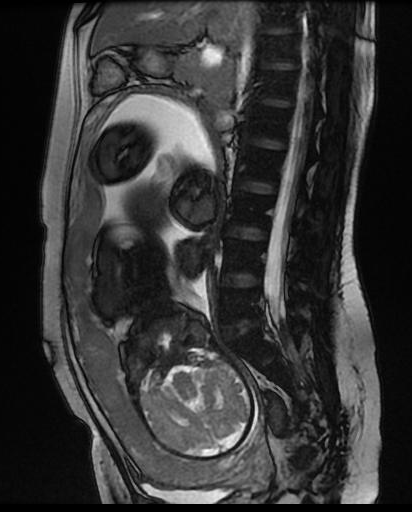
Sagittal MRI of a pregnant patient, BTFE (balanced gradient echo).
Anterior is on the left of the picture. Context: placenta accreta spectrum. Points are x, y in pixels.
Maternal bowel: (186, 70).
Maternal vertebral body: (275, 84) and (246, 208).
Amniotic fluid: (180, 131).
Fetal limb: (143, 266).
Placenta: (110, 396).
Rectum or sigmoid colon: (275, 411).
Cervix: (236, 467).